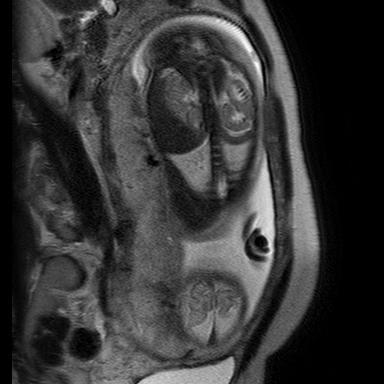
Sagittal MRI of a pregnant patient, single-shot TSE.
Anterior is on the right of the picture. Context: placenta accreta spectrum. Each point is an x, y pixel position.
Position of the fetal trunk: (177, 89).
Position of the amniotic fluid: (195, 165) and (264, 217).
Position of the iliopsoas muscle: (71, 169).
Position of the fetal brain: (194, 319).
Position of the rectum or sigmoid colon: (52, 329).